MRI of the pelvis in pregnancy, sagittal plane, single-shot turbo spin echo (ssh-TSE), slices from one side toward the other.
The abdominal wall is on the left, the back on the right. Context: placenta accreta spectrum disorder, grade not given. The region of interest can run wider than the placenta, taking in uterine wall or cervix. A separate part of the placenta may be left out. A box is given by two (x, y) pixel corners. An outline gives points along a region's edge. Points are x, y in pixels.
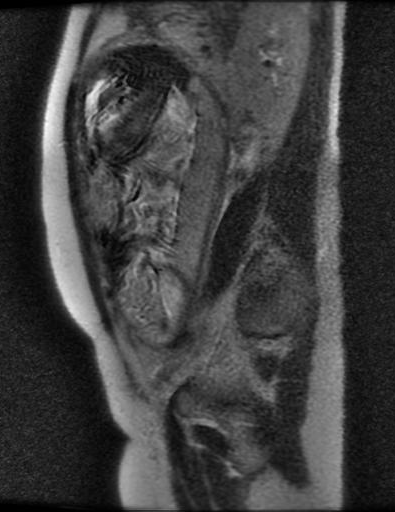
Image 1: region of interest for placenta accreta, outline (201, 74) (221, 104) (226, 149) (193, 290) (173, 259) (183, 187) (199, 139) (199, 100) (191, 79).
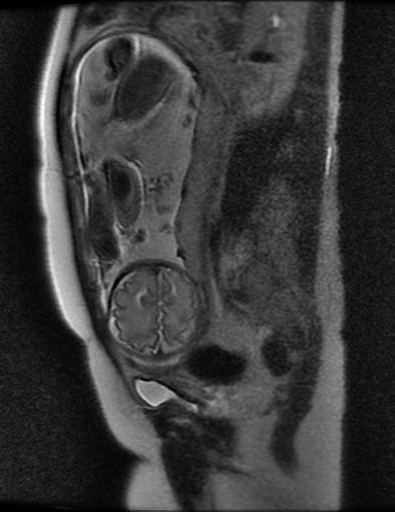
Image 2: region of interest, outline (210, 83) (223, 104) (222, 140) (211, 181) (200, 249) (210, 307) (186, 269) (174, 225) (193, 161) (193, 143) (202, 99).
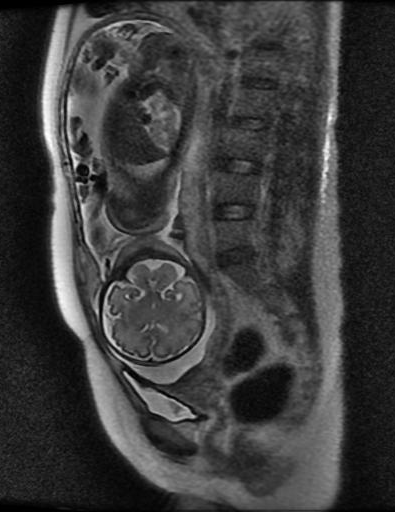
Image 3: region of interest, outline (203, 74) (212, 82) (212, 120) (204, 189) (205, 226) (232, 329) (216, 366) (223, 400) (208, 409) (184, 403) (162, 388) (174, 384) (201, 364) (219, 322) (212, 286) (187, 249) (187, 230) (179, 201).
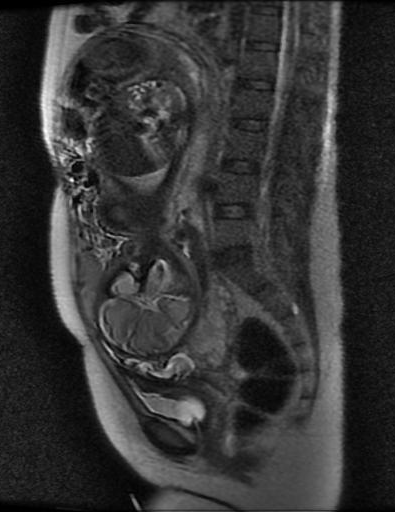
Image 4: region of interest, outline (205, 64) (220, 88) (221, 107) (216, 140) (206, 162) (200, 193) (209, 255) (234, 318) (234, 343) (229, 357) (229, 372) (234, 390) (233, 395) (224, 403) (193, 386) (194, 363) (189, 356) (189, 344) (208, 296) (206, 258) (185, 195) (193, 148) (204, 110).
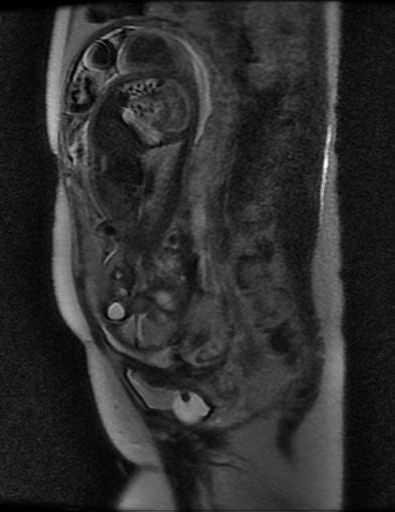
Image 5: region of interest, outline (213, 72) (230, 87) (232, 138) (212, 202) (212, 238) (243, 336) (241, 393) (228, 403) (206, 397) (196, 385) (201, 374) (174, 355) (201, 286) (199, 250) (186, 208) (186, 192) (189, 159) (214, 108).
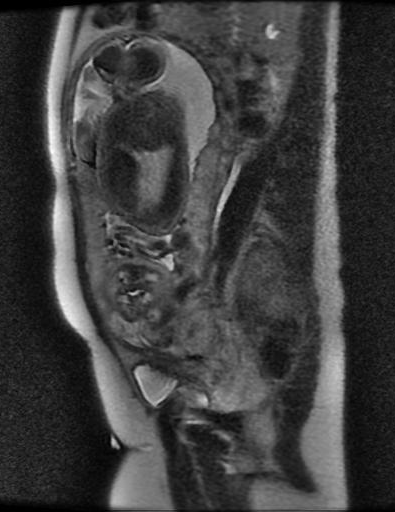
Image 6: region of interest, outline (224, 100) (234, 150) (207, 236) (206, 266) (244, 367) (234, 383) (215, 385) (182, 370) (167, 351) (177, 309) (187, 293) (187, 281) (177, 267) (173, 248) (201, 153).
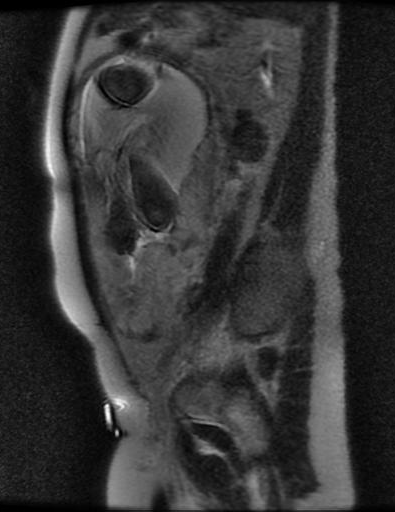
Image 7: region of interest, outline (216, 127) (231, 157) (197, 295) (163, 333) (149, 336) (119, 330) (91, 259) (83, 182) (87, 161) (104, 205) (102, 237) (125, 259) (132, 279) (143, 246) (169, 243) (179, 192) (194, 163) (195, 151).
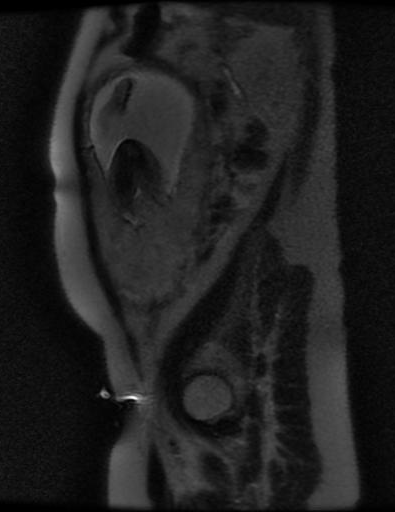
Image 8: region of interest, outline (203, 113) (211, 179) (203, 221) (183, 273) (163, 298) (138, 299) (119, 293) (101, 253) (91, 208) (85, 176) (89, 142) (113, 211) (137, 229) (156, 228) (173, 206) (183, 157).
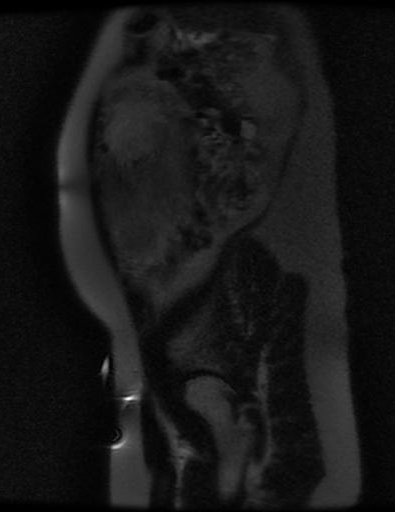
Image 9: region of interest, box (95, 114)-(194, 265).
The region is largest on image 7.